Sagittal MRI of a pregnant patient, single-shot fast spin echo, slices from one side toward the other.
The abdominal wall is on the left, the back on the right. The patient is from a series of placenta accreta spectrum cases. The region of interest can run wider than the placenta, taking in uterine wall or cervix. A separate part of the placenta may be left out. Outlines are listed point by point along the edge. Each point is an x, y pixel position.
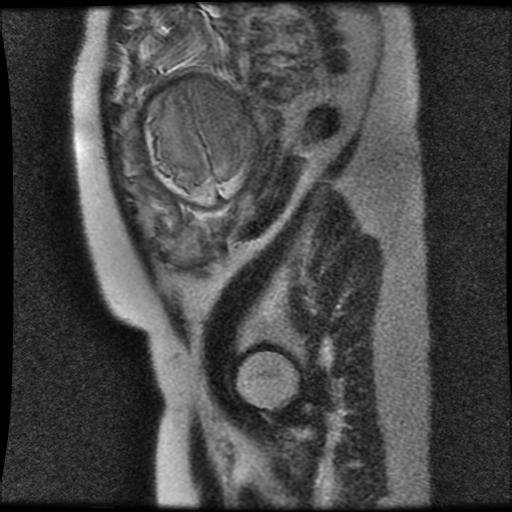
Image 1: placental region of interest, outline 131,109 141,168 164,194 181,204 193,217 205,220 223,219 236,202 239,203 241,210 228,240 215,257 199,267 188,267 166,258 141,237 137,228 117,163.
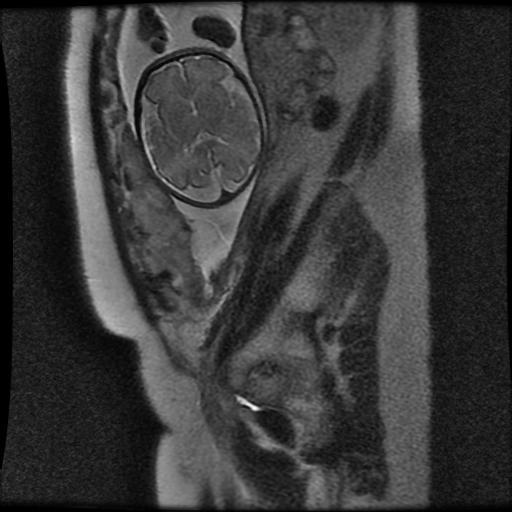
Image 2: region of interest, outline 124,120 141,162 189,232 200,280 199,313 153,312 140,287 121,227 111,163.
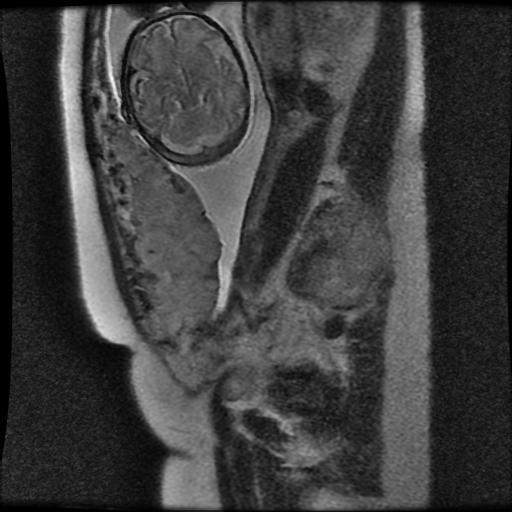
Image 3: region of interest, outline 110,92 128,130 187,185 221,237 217,299 192,346 167,346 150,336 132,298 101,174.
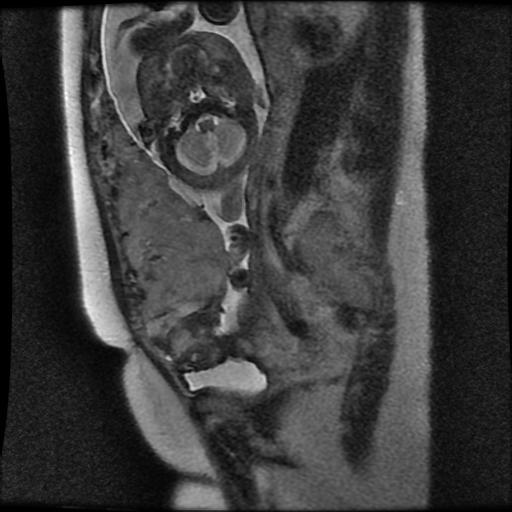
Image 4: region of interest, outline 107,91 123,129 140,152 162,171 179,198 215,223 225,271 216,335 238,329 241,303 248,294 248,180 268,132 258,191 257,236 265,280 292,342 284,358 268,371 246,360 227,360 215,368 191,372 174,370 158,358 140,332 118,275 93,161 95,126.
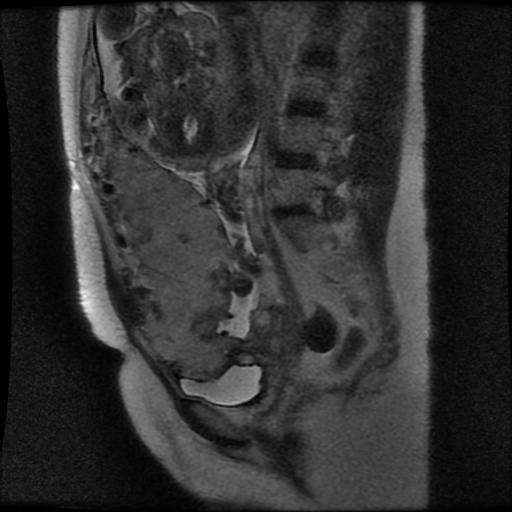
Image 5: region of interest, outline 116,127 154,163 189,183 215,214 229,278 215,332 238,338 263,282 243,195 246,162 261,131 264,206 300,318 297,356 281,373 254,364 200,380 183,374 152,343 142,295 95,179 103,143.
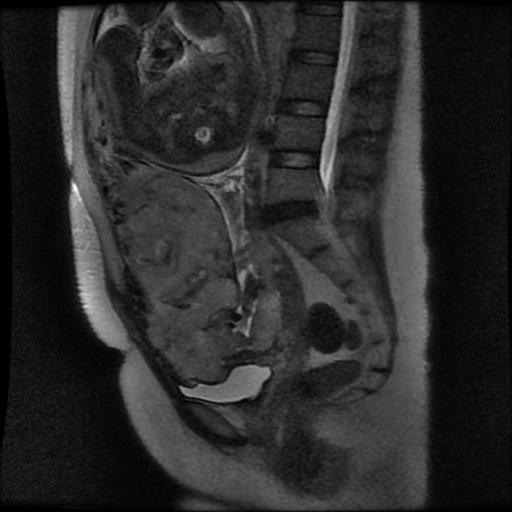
Image 6: region of interest, outline 98,142 184,176 216,202 240,281 232,327 252,339 258,283 242,215 254,155 261,219 301,290 302,345 281,351 269,364 238,364 221,380 180,380 129,288 126,256 100,193.
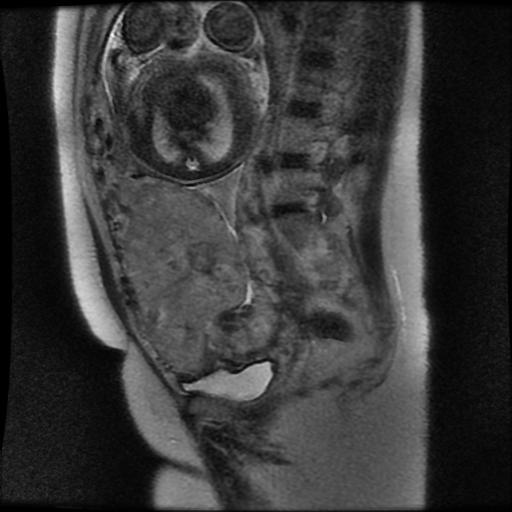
Image 7: region of interest, outline 271,107 260,190 290,287 290,335 277,356 238,371 177,376 138,329 95,179 138,174 205,195 223,217 243,264 244,297 236,307 244,311 252,281 236,233 238,196.
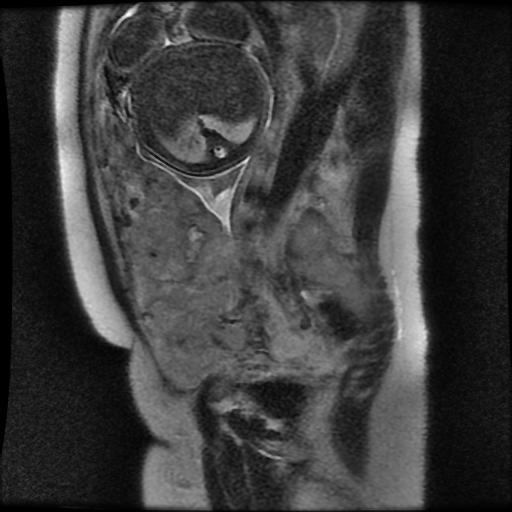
Image 8: region of interest, outline 278,116 257,230 264,312 258,331 233,352 169,349 155,339 128,273 121,222 133,164 152,164 233,236 235,195.
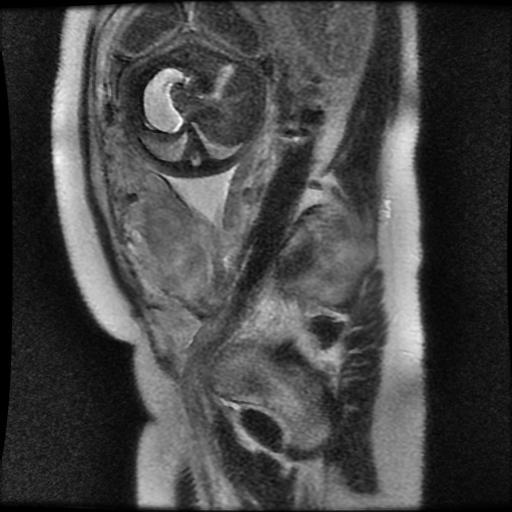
Image 9: region of interest, outline 261,153 271,154 257,215 219,310 200,315 154,283 116,227 111,201 119,177 131,166 144,167 217,225 238,168.
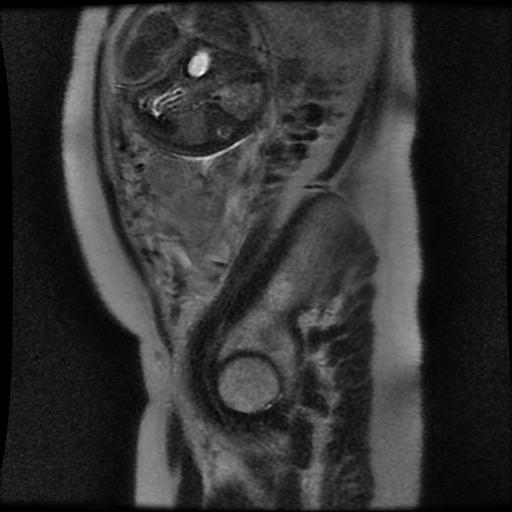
Image 10: region of interest, outline 271,129 253,213 229,269 201,294 159,272 130,228 120,193 123,175 149,153 194,161 208,174 220,157.
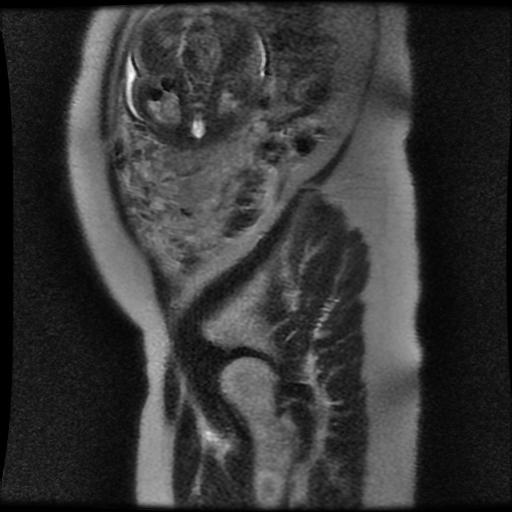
Image 11: region of interest, outline 267,121 246,186 214,236 187,237 147,216 130,187 128,130 156,147 194,153.